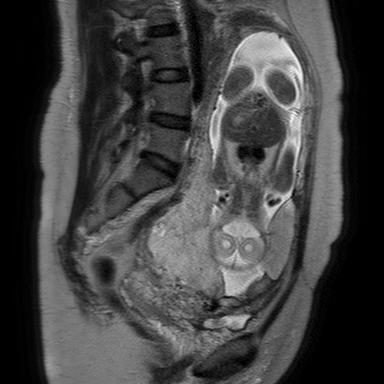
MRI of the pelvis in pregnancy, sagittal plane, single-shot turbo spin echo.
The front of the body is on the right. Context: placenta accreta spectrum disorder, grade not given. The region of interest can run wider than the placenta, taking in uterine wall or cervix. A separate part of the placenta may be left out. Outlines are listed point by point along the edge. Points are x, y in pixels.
- The placenta accreta region of interest fills about 9% of the picture.
Placenta accreta region of interest: outline (204, 125) (188, 151) (180, 202) (155, 217) (141, 231) (141, 261) (125, 280) (125, 289) (133, 301) (168, 321) (198, 322) (206, 316) (249, 312) (261, 306) (280, 278) (290, 253) (296, 207) (291, 197) (277, 210) (271, 224) (271, 243) (263, 257) (266, 272) (249, 287) (241, 301) (236, 296) (225, 295) (223, 279) (207, 246) (216, 196) (208, 183) (211, 155).